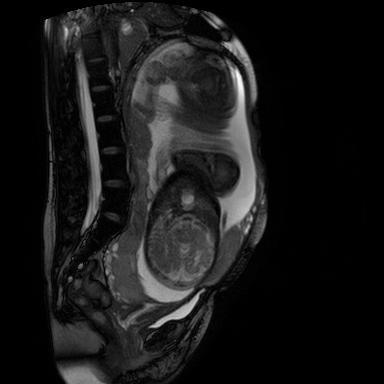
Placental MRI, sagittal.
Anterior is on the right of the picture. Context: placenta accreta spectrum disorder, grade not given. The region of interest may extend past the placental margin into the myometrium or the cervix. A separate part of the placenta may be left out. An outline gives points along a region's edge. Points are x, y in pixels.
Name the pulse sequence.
Balanced SSFP.
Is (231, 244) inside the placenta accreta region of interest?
Yes, it lies within the region.
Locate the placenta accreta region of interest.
Placenta accreta region of interest: outline (236, 228) (230, 229) (223, 236) (211, 270) (197, 286) (213, 285) (232, 266) (241, 248) (241, 240).